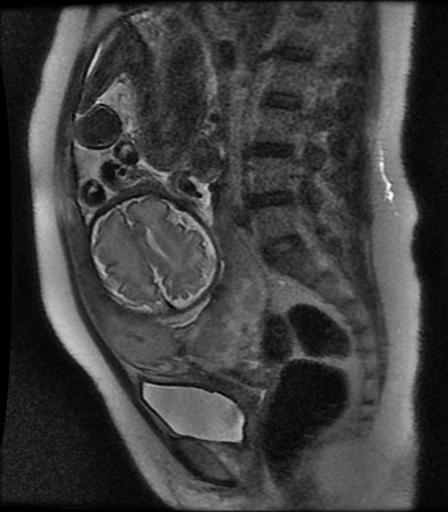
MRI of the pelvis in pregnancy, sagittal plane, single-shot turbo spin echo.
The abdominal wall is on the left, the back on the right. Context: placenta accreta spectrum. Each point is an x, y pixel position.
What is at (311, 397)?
Rectum or sigmoid colon.
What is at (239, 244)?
Placenta.
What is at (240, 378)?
Cervix.
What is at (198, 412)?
Maternal bladder.
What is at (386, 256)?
Subcutaneous fat.